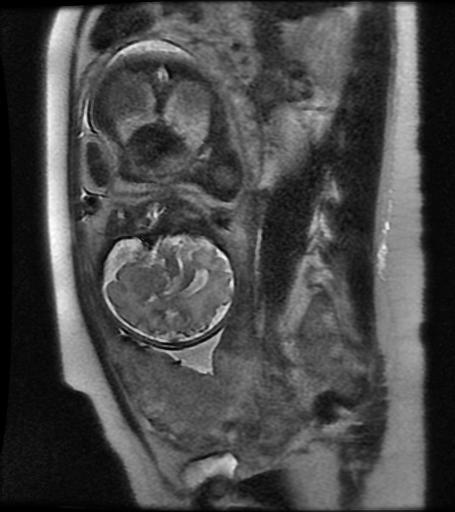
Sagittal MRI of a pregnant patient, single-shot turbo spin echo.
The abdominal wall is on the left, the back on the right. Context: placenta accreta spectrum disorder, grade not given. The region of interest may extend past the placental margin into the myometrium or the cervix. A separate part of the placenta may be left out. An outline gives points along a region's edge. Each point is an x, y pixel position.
Position of the region of interest for placenta accreta: outline (250, 192) (259, 202) (254, 217) (257, 240) (250, 271) (250, 301) (267, 380) (279, 398) (280, 416) (267, 432) (202, 446) (174, 445) (145, 427) (134, 408) (103, 340) (98, 301) (115, 332) (168, 356) (179, 366) (216, 377) (216, 354) (240, 301) (241, 270) (230, 242) (231, 220) (239, 198).
The region takes up about 7% of the picture's area. From top to bottom the region covers roughly 50% of the picture.